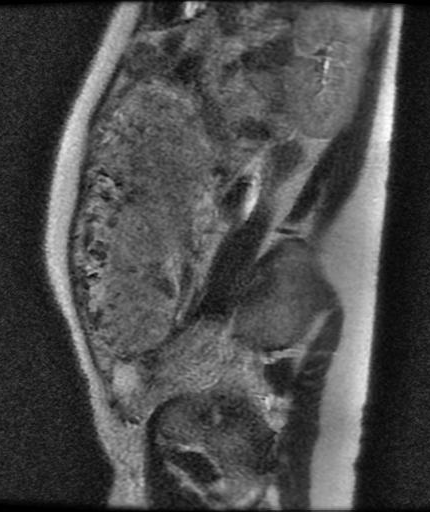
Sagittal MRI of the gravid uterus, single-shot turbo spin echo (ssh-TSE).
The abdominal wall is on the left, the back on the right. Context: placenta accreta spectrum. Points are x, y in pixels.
Position of the maternal kidney: (303, 80).
Position of the placenta: (137, 195) and (140, 331).
Position of the iliopsoas muscle: (232, 283).
Position of the gluteal muscle: (304, 386).
Position of the femoral head: (235, 412).
Position of the hip or thigh muscle: (160, 481).